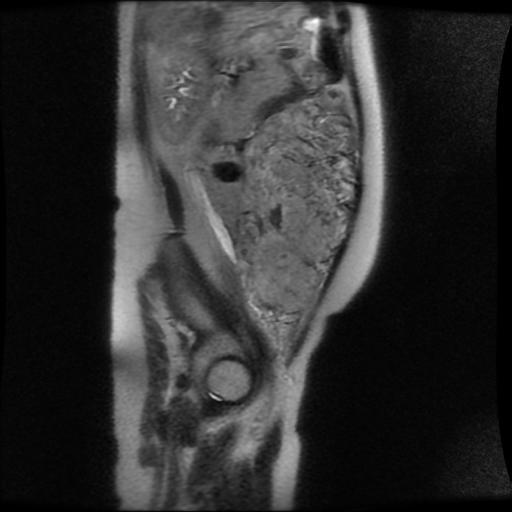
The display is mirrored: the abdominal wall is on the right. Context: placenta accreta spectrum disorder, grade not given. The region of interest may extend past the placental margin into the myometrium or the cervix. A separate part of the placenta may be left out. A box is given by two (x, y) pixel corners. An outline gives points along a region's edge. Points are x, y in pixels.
Sagittal MRI of a pregnant patient, single-shot turbo spin echo, slices from one side toward the other.
Image 1: placental region of interest, box (240, 98)-(353, 319).
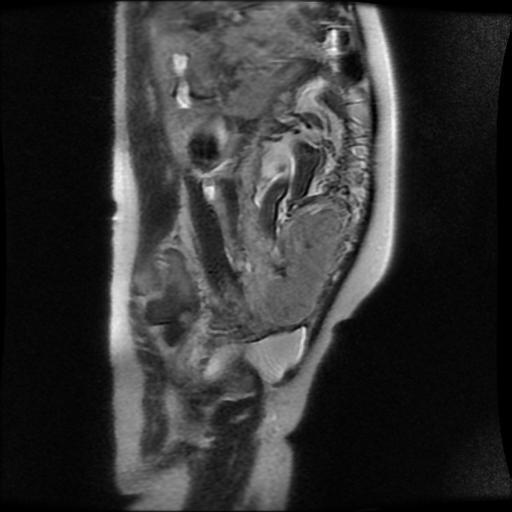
Image 2: region of interest, outline (254, 133) (241, 160) (238, 185) (237, 276) (248, 329) (261, 338) (301, 325) (324, 296) (355, 246) (363, 224) (363, 196) (354, 181) (345, 181) (304, 203) (284, 229) (281, 270) (270, 275) (268, 241) (250, 198) (257, 161).
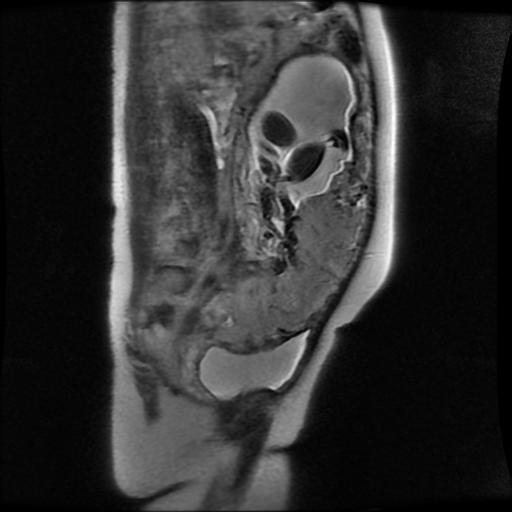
Image 3: region of interest, outline (357, 166) (301, 202) (282, 267) (240, 249) (226, 259) (197, 304) (219, 346) (269, 350) (319, 317) (360, 235) (366, 176).
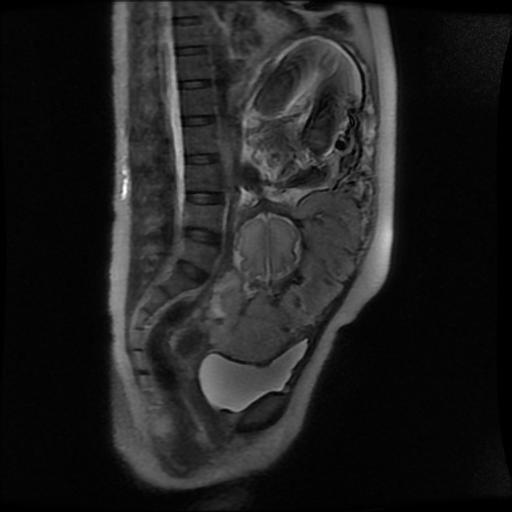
Image 4: region of interest, outline (361, 175) (298, 201) (298, 264) (272, 291) (244, 301) (240, 278) (222, 262) (210, 291) (175, 319) (167, 335) (185, 364) (195, 371) (204, 357) (219, 353) (264, 366) (309, 335) (358, 269) (369, 237) (377, 184).
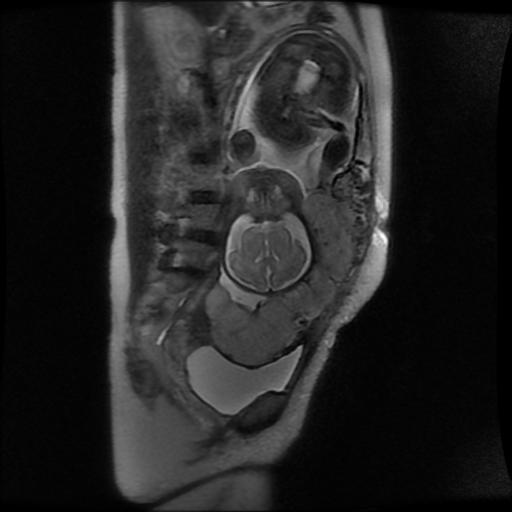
Image 5: region of interest, outline (356, 165) (337, 176) (336, 194) (311, 192) (305, 201) (315, 246) (299, 284) (250, 312) (230, 301) (215, 265) (174, 317) (164, 348) (174, 365) (200, 344) (211, 344) (231, 362) (252, 368) (276, 360) (310, 334) (358, 269) (368, 243) (373, 184).
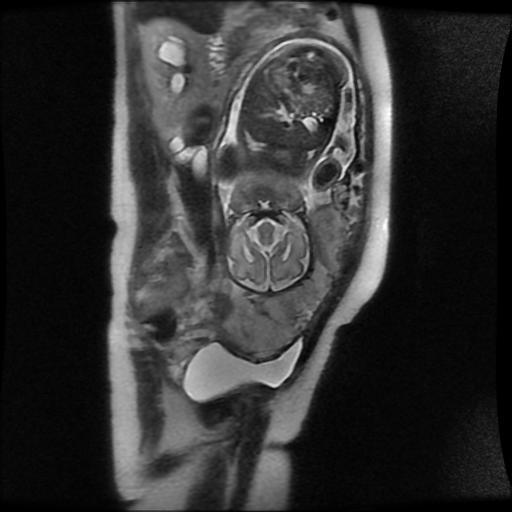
Image 6: region of interest, outline (356, 195) (319, 208) (307, 221) (311, 262) (305, 280) (286, 296) (250, 299) (238, 295) (224, 278) (214, 237) (208, 292) (214, 332) (227, 349) (256, 362) (275, 358) (313, 322) (354, 249) (360, 219).
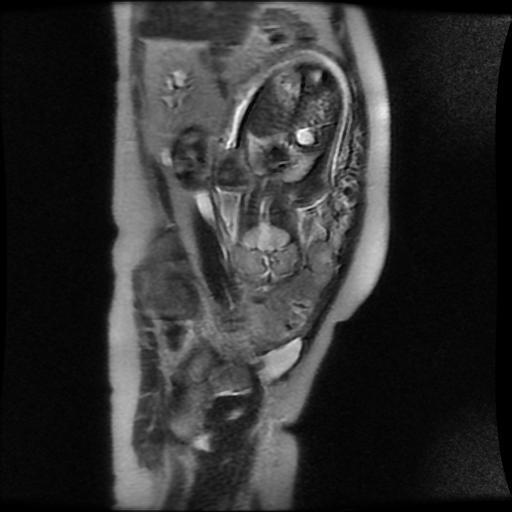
Image 7: region of interest, outline (347, 230) (309, 245) (303, 266) (262, 302) (244, 299) (232, 274) (230, 302) (245, 358) (276, 350) (303, 331) (344, 264).
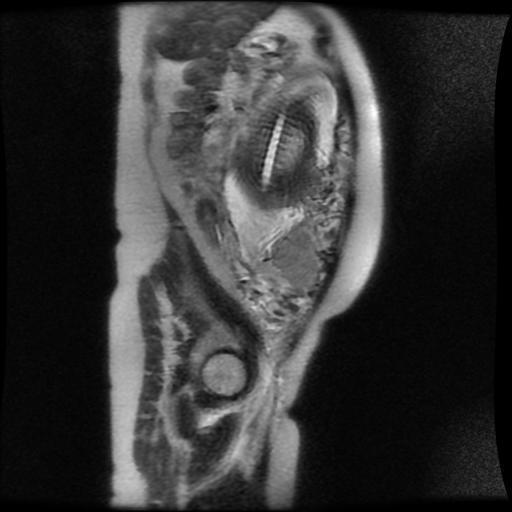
Image 8: region of interest, outline (330, 214) (299, 223) (272, 254) (246, 264) (227, 218) (224, 241) (231, 266) (245, 297) (262, 319) (275, 324) (297, 315) (320, 292) (335, 241) (336, 220).